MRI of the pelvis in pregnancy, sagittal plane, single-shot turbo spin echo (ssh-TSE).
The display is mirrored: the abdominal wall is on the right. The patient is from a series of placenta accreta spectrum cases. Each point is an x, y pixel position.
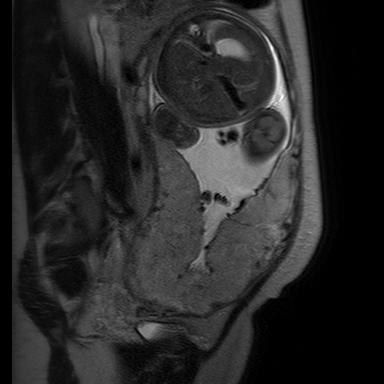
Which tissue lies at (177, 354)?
Pubic bone.
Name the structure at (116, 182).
Iliopsoas muscle.
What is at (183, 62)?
Fetal trunk.
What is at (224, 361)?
Subcutaneous fat.
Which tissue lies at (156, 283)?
Placenta.